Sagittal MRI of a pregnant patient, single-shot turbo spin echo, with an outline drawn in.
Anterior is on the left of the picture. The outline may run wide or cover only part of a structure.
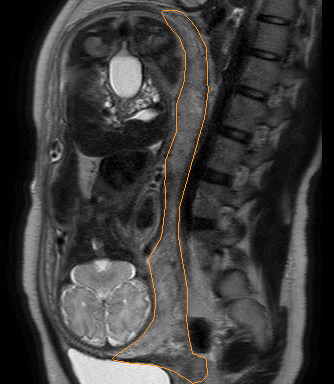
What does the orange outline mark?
The region of interest for placenta accreta. At its thickest the region measures about 10% of its long extent.